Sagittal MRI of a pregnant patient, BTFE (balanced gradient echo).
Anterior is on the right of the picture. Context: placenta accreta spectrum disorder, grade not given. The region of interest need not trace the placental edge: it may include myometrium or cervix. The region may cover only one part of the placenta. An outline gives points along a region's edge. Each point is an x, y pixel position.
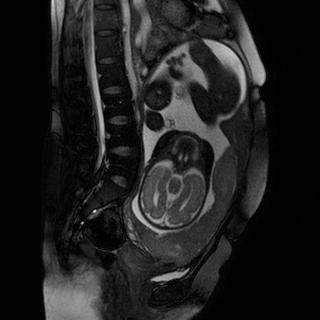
- The placenta accreta region of interest fills about 5% of the picture.
- From top to bottom the region covers roughly 40% of the picture.
Placenta accreta region of interest: outline 231,144 214,170 213,204 190,228 157,234 135,218 130,200 124,200 121,211 128,240 119,249 119,261 125,273 146,277 168,272 185,266 202,249 231,207 239,185 238,160.